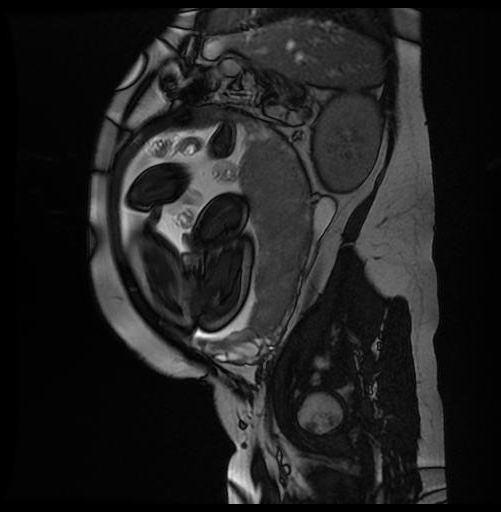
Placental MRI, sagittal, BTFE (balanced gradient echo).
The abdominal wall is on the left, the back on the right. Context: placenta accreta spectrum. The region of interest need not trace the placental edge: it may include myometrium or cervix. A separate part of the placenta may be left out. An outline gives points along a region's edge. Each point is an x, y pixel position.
The placenta accreta region of interest takes up about 5% of the picture's area.
Placenta accreta region of interest: outline 258,122 295,148 314,216 307,260 284,333 261,361 230,361 212,357 194,339 217,341 231,332 245,331 257,301 259,238 251,199 239,172.